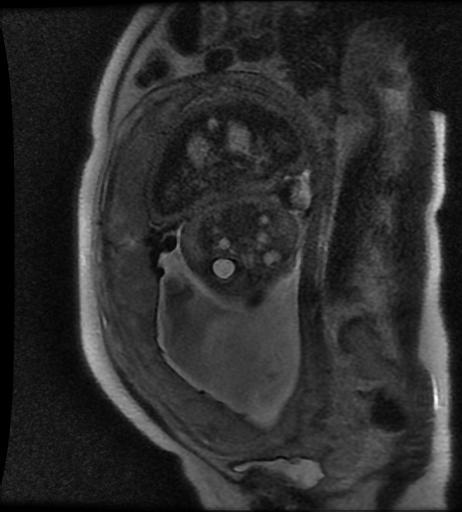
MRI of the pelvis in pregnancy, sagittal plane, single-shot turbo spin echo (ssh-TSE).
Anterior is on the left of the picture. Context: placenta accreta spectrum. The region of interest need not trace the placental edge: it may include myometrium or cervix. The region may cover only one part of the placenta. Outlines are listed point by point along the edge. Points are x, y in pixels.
- The placenta accreta region of interest takes up about 6% of the picture's area.
- It spans about 70% of the picture's height.
Position of the placenta accreta region of interest: outline 178,97 186,100 167,124 141,198 155,262 154,335 182,382 245,423 265,428 256,447 241,455 204,445 140,378 108,302 103,221 119,149 149,113.